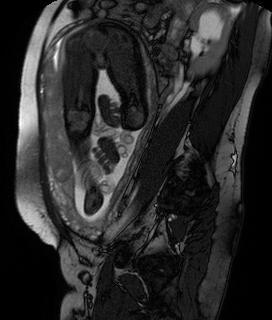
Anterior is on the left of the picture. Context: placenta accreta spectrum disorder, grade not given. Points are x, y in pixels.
Sagittal MRI of the gravid uterus, balanced SSFP.
Fetal limb: (92, 39) and (79, 75).
Iliopsoas muscle: (176, 123).
Placenta: (52, 133).
Subcutaneous fat: (35, 211).
Hip bone: (163, 266).
Gluteal muscle: (189, 282).